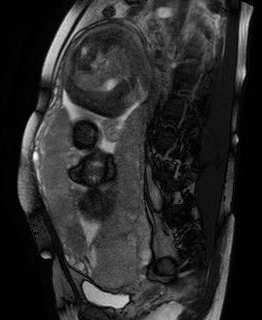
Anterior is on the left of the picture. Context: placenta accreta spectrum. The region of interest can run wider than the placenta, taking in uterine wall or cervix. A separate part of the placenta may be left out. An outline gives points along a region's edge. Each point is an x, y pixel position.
Sagittal MRI of the gravid uterus, BTFE (balanced gradient echo).
The placenta accreta region of interest fills about 14% of the picture. From top to bottom the region covers roughly 60% of the picture.
{"placenta accreta region of interest": "outline 141,102 149,102 143,135 145,202 152,230 149,262 128,286 102,290 66,261 40,194 32,162 34,141 43,121 62,107 71,131 66,179 90,251 115,206 116,149 128,117"}